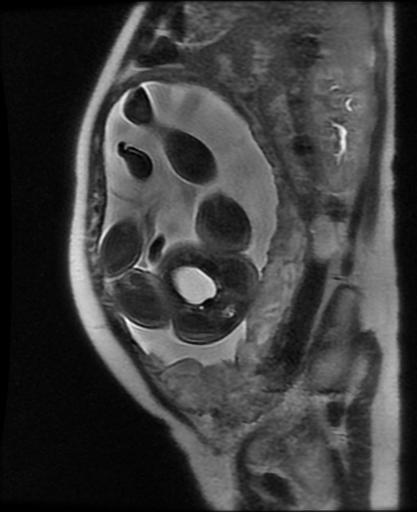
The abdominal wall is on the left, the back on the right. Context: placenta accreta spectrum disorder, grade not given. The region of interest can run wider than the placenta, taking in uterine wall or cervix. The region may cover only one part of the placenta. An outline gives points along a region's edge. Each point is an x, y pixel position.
MRI of the pelvis in pregnancy, sagittal plane, single-shot turbo spin echo (ssh-TSE).
Placenta accreta region of interest: outline 271,150 294,188 306,241 300,272 266,356 266,366 276,392 264,415 251,421 227,422 206,418 160,397 145,369 141,352 152,354 160,364 168,366 181,360 191,360 206,369 220,363 239,364 240,350 248,333 246,315 270,269 269,248 276,233 280,207.
- The region fills about 6% of the picture.
- At its thickest the region measures about 20% of its long extent.